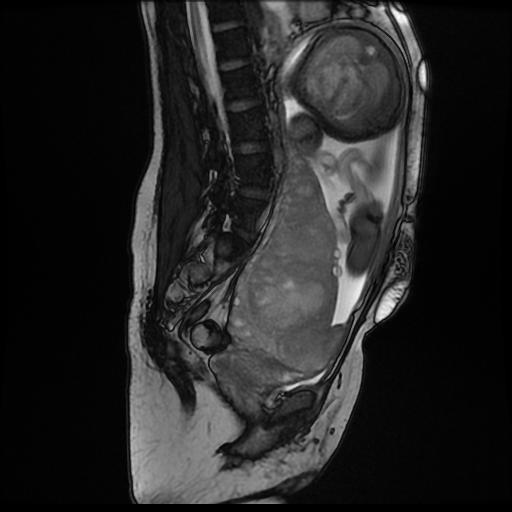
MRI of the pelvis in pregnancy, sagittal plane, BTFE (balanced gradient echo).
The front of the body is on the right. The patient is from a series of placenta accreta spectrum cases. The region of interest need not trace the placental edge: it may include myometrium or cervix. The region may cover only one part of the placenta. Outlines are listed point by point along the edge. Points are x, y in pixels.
Region of interest for placenta accreta: outline 303,155 284,167 269,222 236,281 229,323 235,337 209,362 218,383 274,386 304,378 323,370 346,340 349,323 330,327 337,281 333,222.
The region spans about 45% of the picture's height. It fills about 7% of the picture.